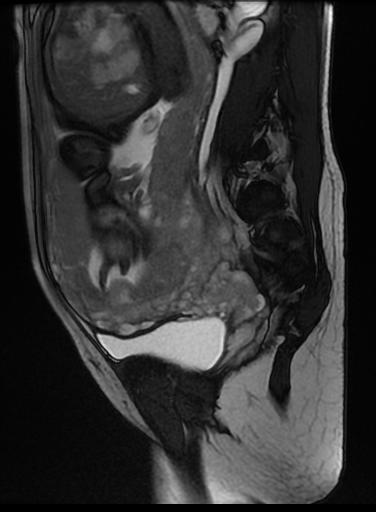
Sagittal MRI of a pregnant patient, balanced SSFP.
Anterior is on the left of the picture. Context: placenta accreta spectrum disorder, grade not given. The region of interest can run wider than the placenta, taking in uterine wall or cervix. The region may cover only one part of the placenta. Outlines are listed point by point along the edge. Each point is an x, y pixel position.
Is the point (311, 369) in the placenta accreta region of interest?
No.
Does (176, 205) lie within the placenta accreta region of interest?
Yes, it is inside.
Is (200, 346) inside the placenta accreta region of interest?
No.
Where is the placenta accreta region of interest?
Placenta accreta region of interest: outline 184,8 214,61 197,177 218,229 220,254 196,301 147,330 115,336 79,317 58,288 46,254 42,177 53,163 80,192 94,287 106,294 119,278 138,284 154,250 151,179 161,134 193,79 173,16.